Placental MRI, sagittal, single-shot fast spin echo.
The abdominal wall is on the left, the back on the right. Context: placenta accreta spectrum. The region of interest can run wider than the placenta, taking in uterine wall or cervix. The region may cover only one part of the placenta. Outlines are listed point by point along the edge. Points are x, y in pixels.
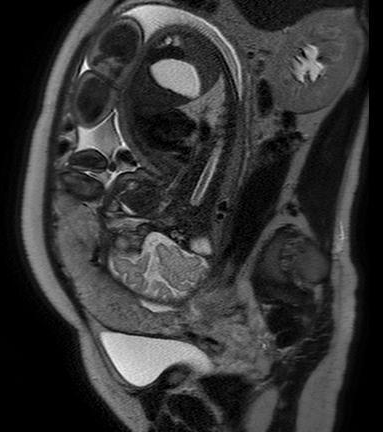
Position of the placental region of interest: outline 54,191 75,199 92,214 96,221 92,255 97,266 156,315 184,312 191,319 186,331 162,337 110,329 80,302 59,272 50,242 50,204.
The region spans about 35% of the picture's height.